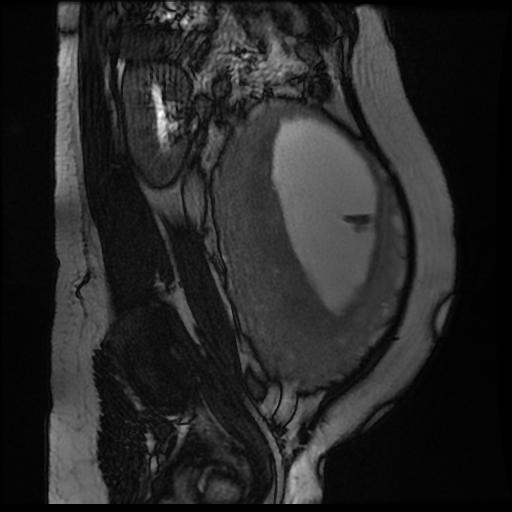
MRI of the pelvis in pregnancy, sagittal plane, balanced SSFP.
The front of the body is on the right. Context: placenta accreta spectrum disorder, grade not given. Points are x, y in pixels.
Position of the amniotic fluid: (343, 194) and (337, 256).
Position of the paraspinal muscle: (120, 212).
Position of the subcutaneous fat: (83, 241) and (80, 411).
Position of the placenta: (301, 306).
Position of the gluteal muscle: (122, 456).